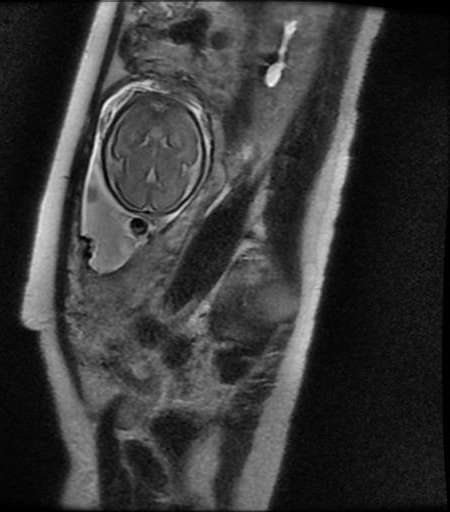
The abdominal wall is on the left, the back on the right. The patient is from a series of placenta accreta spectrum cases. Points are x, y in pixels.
Sagittal MRI of the gravid uterus, single-shot fast spin echo.
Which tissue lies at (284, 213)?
Paraspinal muscle.
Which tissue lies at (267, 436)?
Subcutaneous fat.
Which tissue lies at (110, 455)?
Hip or thigh muscle.
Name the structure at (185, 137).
Fetal brain.
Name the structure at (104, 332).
Placenta.